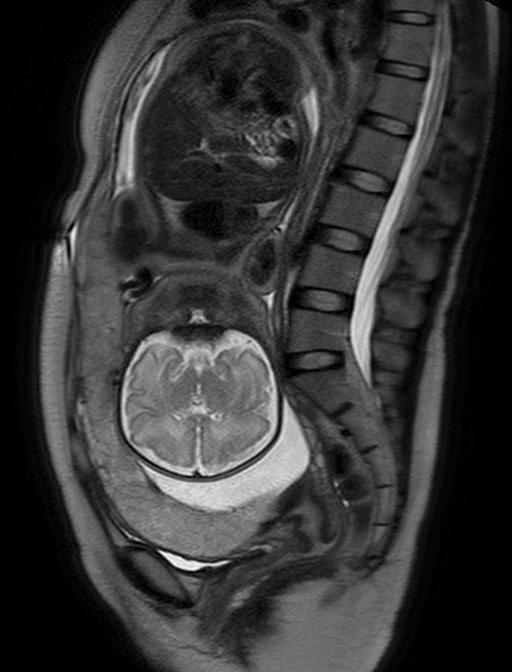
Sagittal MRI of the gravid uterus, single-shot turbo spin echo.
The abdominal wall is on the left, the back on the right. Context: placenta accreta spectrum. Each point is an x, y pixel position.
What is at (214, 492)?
Amniotic fluid.
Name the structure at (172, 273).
Fetal face or neck.
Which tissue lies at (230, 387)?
Fetal brain.
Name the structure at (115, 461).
Placenta.
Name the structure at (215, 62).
Fetal trunk.